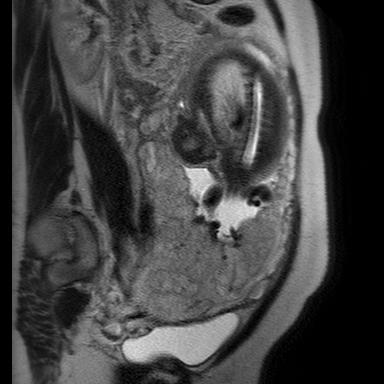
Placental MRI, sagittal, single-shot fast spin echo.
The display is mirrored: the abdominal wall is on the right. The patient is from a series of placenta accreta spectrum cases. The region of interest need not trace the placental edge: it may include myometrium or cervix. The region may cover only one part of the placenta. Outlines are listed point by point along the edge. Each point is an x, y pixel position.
Position of the placental region of interest: outline 140,131 152,229 127,292 130,310 142,320 176,324 220,314 269,288 281,268 291,221 289,183 277,208 265,208 255,221 242,225 237,243 217,244 202,236 176,160 156,136.
From top to bottom the region covers roughly 50% of the picture.